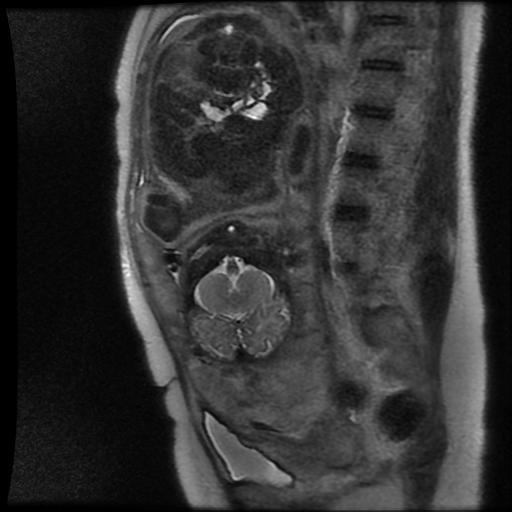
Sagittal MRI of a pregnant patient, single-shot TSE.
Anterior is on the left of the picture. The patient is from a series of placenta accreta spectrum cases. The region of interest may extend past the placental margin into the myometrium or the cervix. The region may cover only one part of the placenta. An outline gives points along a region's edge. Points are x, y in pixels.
Position of the region of interest for placenta accreta: outline 306,199 311,199 311,239 332,385 354,432 342,464 300,478 272,463 261,451 242,444 203,400 147,278 136,239 142,234 161,251 175,286 177,323 209,362 248,369 277,359 294,328 300,216.
- From top to bottom the region covers roughly 55% of the picture.
- It takes up about 7% of the picture's area.